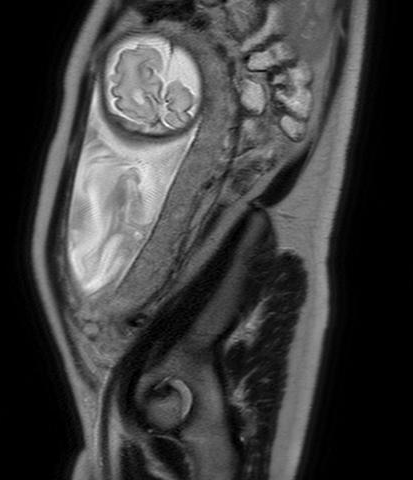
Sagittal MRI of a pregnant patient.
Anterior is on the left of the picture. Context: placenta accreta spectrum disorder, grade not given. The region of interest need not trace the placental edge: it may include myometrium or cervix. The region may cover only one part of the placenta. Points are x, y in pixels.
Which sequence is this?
Single-shot TSE.
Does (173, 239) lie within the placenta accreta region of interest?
Yes, it lies within the region.
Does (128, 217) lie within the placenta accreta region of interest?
No, it lies outside the region.